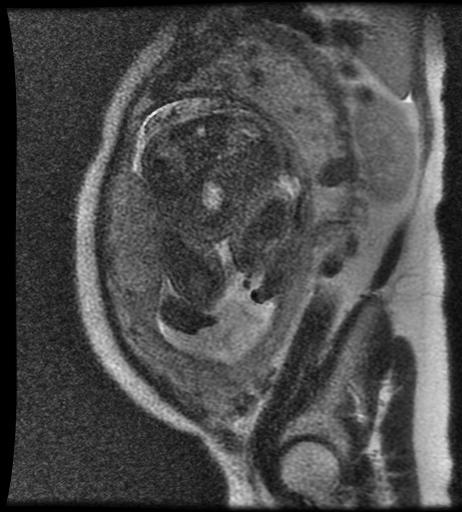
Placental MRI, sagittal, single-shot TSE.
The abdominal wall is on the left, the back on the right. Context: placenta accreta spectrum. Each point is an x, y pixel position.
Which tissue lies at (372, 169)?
Maternal kidney.
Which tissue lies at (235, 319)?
Amniotic fluid.
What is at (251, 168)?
Fetal trunk.